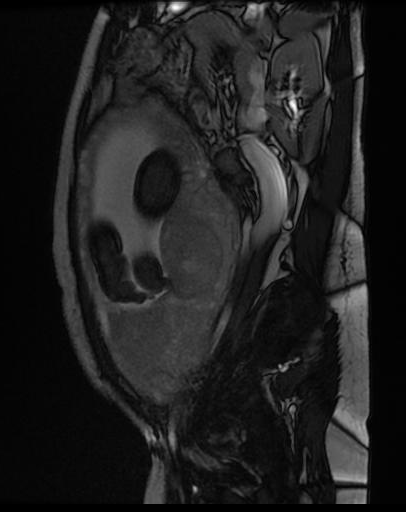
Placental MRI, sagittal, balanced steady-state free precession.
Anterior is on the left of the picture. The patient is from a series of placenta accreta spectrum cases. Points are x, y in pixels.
{"maternal bowel": "(229, 123)", "amniotic fluid": "(126, 169)", "fetal limb": "(110, 257)", "placenta": "(192, 289) and (151, 320)", "subcutaneous fat": "(346, 305)", "gluteal muscle": "(318, 386) and (268, 446)"}